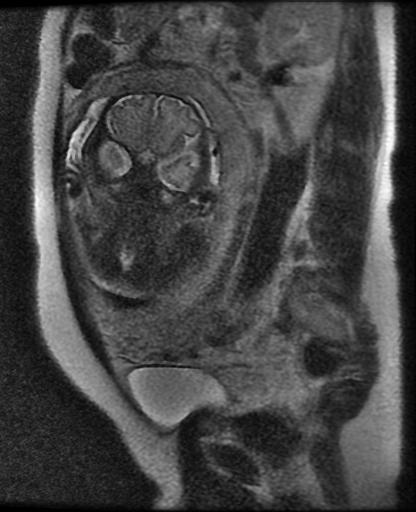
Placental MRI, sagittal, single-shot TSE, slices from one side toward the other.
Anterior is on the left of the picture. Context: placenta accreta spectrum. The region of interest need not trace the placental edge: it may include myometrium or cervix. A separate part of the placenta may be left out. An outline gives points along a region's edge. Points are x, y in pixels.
Image 1: placenta accreta region of interest, outline (129, 62) (206, 70) (249, 128) (257, 164) (251, 209) (203, 340) (192, 356) (171, 362) (128, 357) (126, 345) (141, 323) (205, 258) (219, 188) (221, 148) (217, 127) (204, 104) (176, 90) (132, 89) (70, 105) (99, 71).
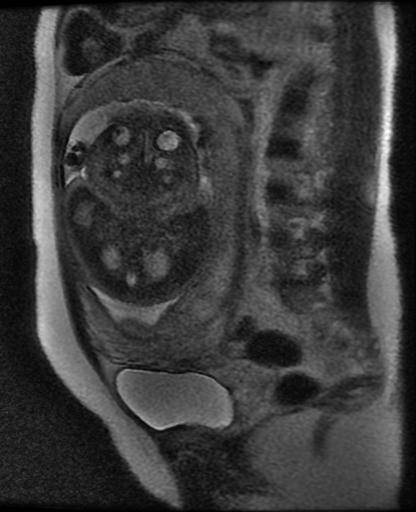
Image 2: region of interest, outline (150, 50) (182, 56) (213, 74) (242, 102) (252, 121) (242, 279) (234, 318) (225, 350) (198, 370) (133, 367) (124, 357) (132, 341) (145, 337) (196, 284) (210, 258) (218, 221) (219, 183) (202, 121) (181, 105) (130, 97) (105, 102) (78, 117) (59, 144) (56, 132) (71, 94) (89, 73) (117, 57).
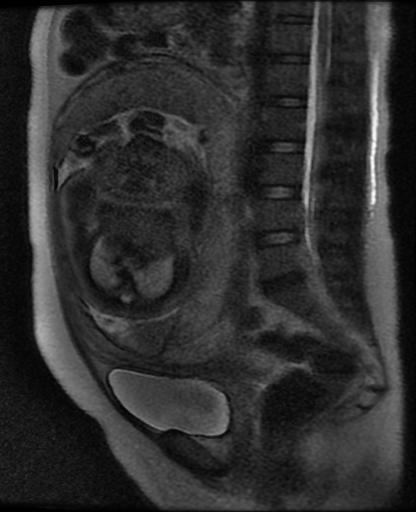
Image 3: region of interest, outline (172, 57) (202, 70) (224, 87) (245, 121) (249, 241) (245, 337) (261, 348) (298, 354) (283, 380) (261, 395) (167, 375) (142, 364) (168, 351) (194, 296) (200, 270) (203, 218) (216, 160) (193, 125) (165, 111) (118, 111) (80, 130) (68, 158) (50, 170) (54, 132) (83, 83) (105, 68).
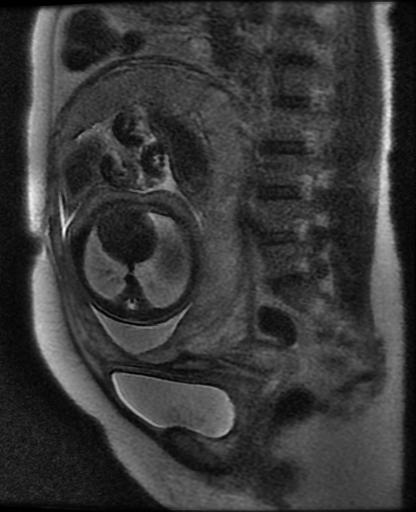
Image 4: region of interest, outline (148, 58) (183, 63) (214, 80) (235, 101) (245, 127) (251, 154) (243, 201) (248, 334) (295, 356) (290, 381) (269, 395) (137, 357) (173, 340) (201, 280) (212, 153) (204, 124) (171, 103) (138, 99) (73, 138) (52, 135) (62, 107) (91, 78).
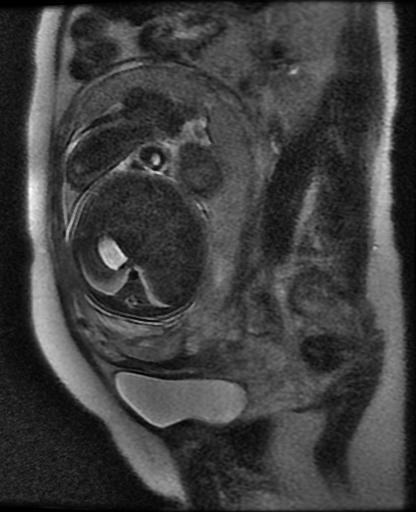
Image 5: region of interest, outline (145, 59) (179, 65) (217, 80) (240, 103) (261, 135) (263, 185) (247, 242) (245, 310) (239, 336) (235, 346) (206, 362) (157, 365) (136, 360) (115, 347) (114, 336) (139, 339) (180, 330) (197, 305) (214, 248) (211, 205) (226, 176) (210, 139) (208, 119) (182, 98) (136, 86) (97, 122) (79, 132) (60, 133) (75, 95) (88, 80) (117, 64).
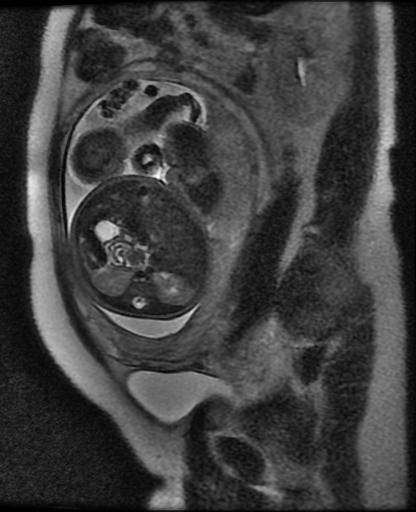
Image 6: region of interest, outline (158, 59) (194, 70) (227, 91) (255, 126) (271, 168) (265, 209) (251, 215) (200, 358) (176, 370) (124, 362) (109, 354) (104, 339) (107, 324) (143, 337) (178, 335) (197, 315) (208, 293) (213, 233) (226, 197) (223, 177) (213, 162) (209, 108) (204, 97) (185, 84) (125, 76) (130, 62).
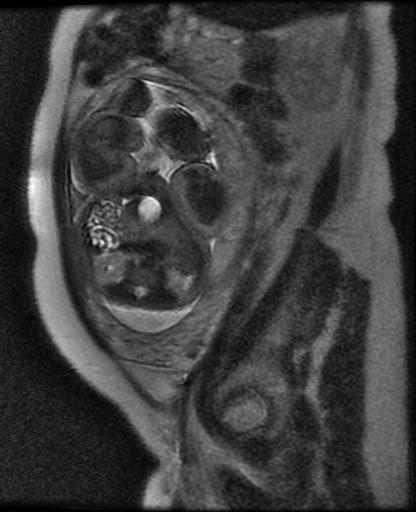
Image 7: region of interest, outline (145, 66) (167, 69) (220, 101) (247, 134) (259, 193) (249, 248) (222, 292) (205, 294) (230, 212) (217, 142) (205, 113) (182, 89) (139, 75).